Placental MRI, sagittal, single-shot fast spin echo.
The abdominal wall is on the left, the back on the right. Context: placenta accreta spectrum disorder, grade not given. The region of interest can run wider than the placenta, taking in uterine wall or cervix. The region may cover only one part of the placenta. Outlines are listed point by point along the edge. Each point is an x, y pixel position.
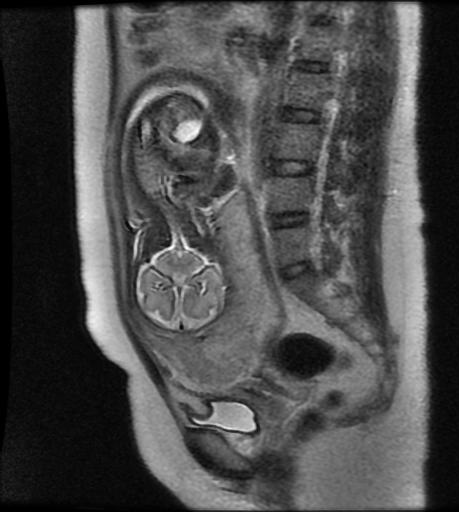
The region of interest for placenta accreta takes up about 6% of the picture's area. It spans about 45% of the picture's height.
{"region of interest for placenta accreta": "outline 246,190 282,314 268,362 289,379 314,385 282,421 248,399 196,392 174,380 136,328 131,308 168,336 195,337 218,322 230,307 234,282 217,223 235,194"}